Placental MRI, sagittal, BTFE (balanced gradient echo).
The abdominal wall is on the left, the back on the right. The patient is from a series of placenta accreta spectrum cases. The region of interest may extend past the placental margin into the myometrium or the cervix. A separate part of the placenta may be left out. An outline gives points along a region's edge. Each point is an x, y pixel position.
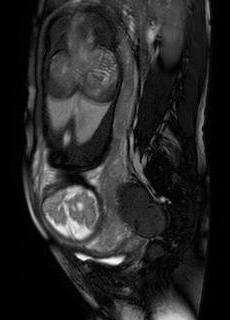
Region of interest for placenta accreta: outline 122,37 128,40 137,69 137,94 126,148 128,168 118,184 115,200 118,219 129,228 124,242 109,252 96,254 92,249 105,226 107,210 99,184 112,157 115,112 125,75.
The region takes up about 5% of the picture's area. It is at most about 10% as thick as it is long.